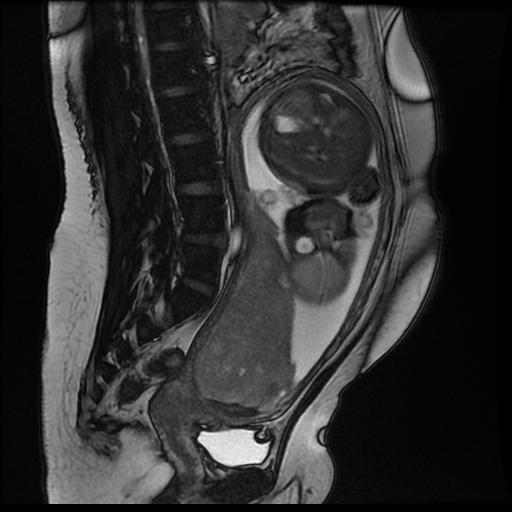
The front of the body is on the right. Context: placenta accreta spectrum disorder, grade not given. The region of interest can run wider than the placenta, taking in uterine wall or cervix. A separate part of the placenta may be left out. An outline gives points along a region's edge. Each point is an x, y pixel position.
MRI of the pelvis in pregnancy, sagittal plane, balanced steady-state free precession.
Region of interest for placenta accreta: outline 254,207 244,215 223,295 181,371 151,399 150,415 162,434 271,418 292,398 291,289 275,225.
Measurements: The region takes up about 7% of the picture's area. From top to bottom the region covers roughly 45% of the picture.